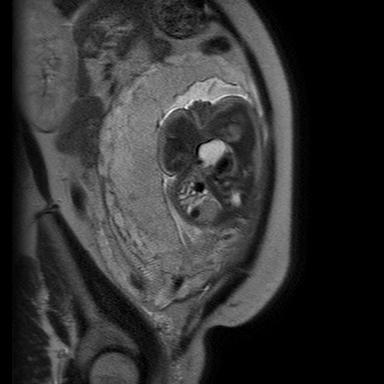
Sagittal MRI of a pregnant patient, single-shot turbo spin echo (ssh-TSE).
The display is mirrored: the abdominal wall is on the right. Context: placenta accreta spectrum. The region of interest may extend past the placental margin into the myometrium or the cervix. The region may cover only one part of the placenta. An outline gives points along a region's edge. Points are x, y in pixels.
The placenta accreta region of interest fills about 10% of the picture.
Placenta accreta region of interest: outline 201,53 171,57 138,72 116,94 102,129 102,186 116,238 154,307 197,293 217,271 190,259 165,207 152,147 158,114 175,94 207,76 248,81 221,58.